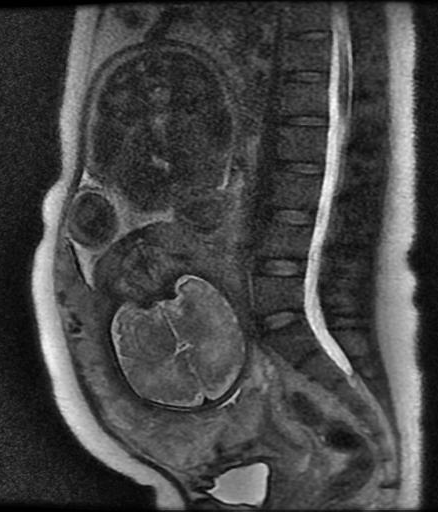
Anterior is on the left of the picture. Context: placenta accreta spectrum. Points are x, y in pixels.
Sagittal MRI of a pregnant patient, single-shot TSE.
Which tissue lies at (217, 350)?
Fetal brain.
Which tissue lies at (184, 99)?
Fetal trunk.
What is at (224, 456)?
Myometrium.
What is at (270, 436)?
Cervix.
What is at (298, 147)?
Maternal vertebral body.